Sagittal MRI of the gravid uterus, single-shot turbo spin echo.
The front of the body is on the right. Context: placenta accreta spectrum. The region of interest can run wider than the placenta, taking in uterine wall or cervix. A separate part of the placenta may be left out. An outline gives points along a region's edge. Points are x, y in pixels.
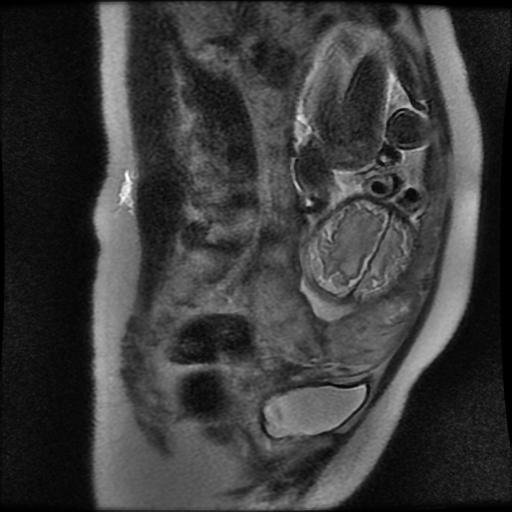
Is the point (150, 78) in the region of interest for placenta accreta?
No, it is outside.
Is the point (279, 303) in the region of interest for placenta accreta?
Yes, it is inside.
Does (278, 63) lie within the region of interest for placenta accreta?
No, it is outside.
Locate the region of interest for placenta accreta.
Region of interest for placenta accreta: outline (284, 96) (261, 203) (255, 280) (261, 365) (285, 377) (356, 373) (376, 366) (400, 338) (436, 247) (441, 203) (437, 193) (410, 268) (395, 287) (365, 310) (323, 319) (296, 287) (301, 218) (288, 172).